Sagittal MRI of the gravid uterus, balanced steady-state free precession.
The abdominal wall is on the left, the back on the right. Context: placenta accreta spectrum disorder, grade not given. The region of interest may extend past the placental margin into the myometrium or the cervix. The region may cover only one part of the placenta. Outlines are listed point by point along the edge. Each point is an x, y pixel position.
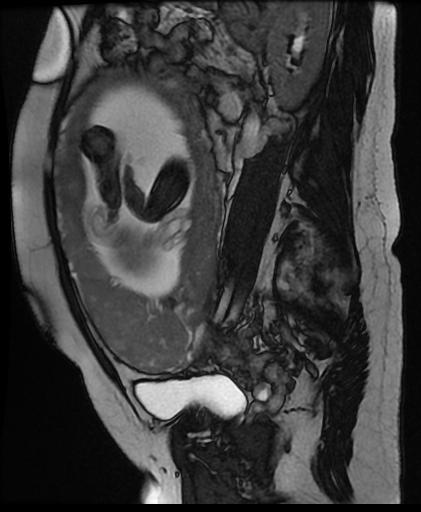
- From top to bottom the region of interest for placenta accreta covers roughly 55% of the picture.
Position of the region of interest for placenta accreta: outline 102,80 91,100 79,144 85,168 82,223 104,269 124,287 147,296 167,293 176,280 191,224 195,175 188,119 164,88 176,87 192,99 209,139 221,198 212,313 195,358 176,370 141,370 104,343 77,291 60,238 53,182 54,143 73,102 94,81.